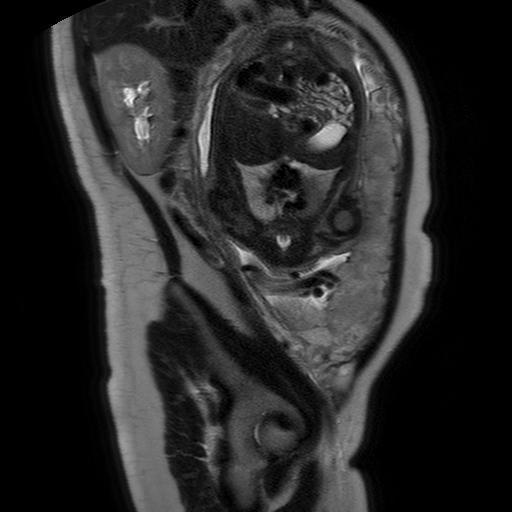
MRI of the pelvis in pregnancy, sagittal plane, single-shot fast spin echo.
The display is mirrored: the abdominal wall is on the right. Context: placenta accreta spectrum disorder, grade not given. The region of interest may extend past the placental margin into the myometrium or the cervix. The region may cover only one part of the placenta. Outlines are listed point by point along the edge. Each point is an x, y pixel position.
Placental region of interest: outline (377, 115) (364, 143) (366, 225) (337, 275) (329, 305) (275, 298) (256, 305) (289, 349) (319, 368) (342, 363) (371, 338) (384, 321) (395, 275) (403, 142) (393, 124).
- The region fills about 5% of the picture.